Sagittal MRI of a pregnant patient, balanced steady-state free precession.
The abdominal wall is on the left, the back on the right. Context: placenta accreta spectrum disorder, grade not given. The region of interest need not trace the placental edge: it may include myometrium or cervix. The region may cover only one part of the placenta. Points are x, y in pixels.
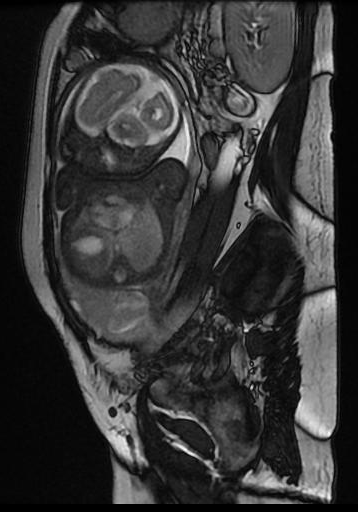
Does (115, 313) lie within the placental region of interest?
Yes, it lies within the region.
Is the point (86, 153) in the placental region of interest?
No, it lies outside the region.